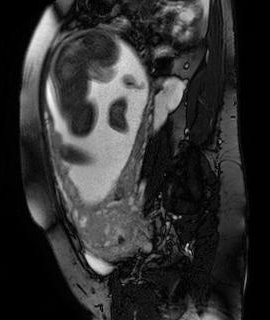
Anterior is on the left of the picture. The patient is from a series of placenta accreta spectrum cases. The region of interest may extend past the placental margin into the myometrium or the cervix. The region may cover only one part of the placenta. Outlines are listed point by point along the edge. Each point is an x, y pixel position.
Placental MRI, sagittal, balanced SSFP.
The placental region of interest takes up about 7% of the picture's area. It spans about 50% of the picture's height.
{"placental region of interest": "outline 149,104 145,139 132,180 131,195 131,201 146,220 148,248 115,262 107,261 88,250 80,241 60,203 55,187 45,111 54,131 57,152 66,176 82,201 94,204 104,199 120,177 140,133"}